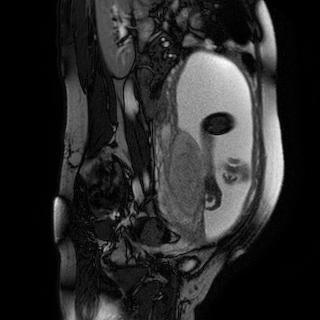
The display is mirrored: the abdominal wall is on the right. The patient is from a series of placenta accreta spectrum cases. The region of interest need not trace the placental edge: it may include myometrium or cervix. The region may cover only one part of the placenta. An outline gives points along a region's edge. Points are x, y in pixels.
Sagittal MRI of a pregnant patient, balanced steady-state free precession.
The placental region of interest is at most about 40% as thick as it is long.
Placental region of interest: outline 154,127 154,204 167,223 205,246 198,148 189,135.